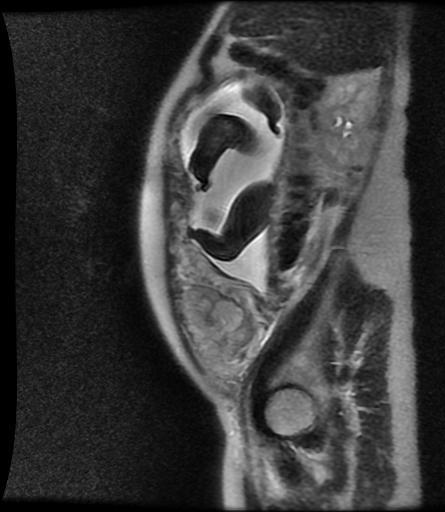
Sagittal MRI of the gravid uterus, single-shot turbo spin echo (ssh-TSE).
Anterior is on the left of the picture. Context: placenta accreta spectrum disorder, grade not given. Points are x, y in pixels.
Fetal limb: (215, 138) and (250, 212).
Iliopsoas muscle: (320, 247).
Amniotic fluid: (252, 262).
Myometrium: (261, 306).
Placenta: (210, 353).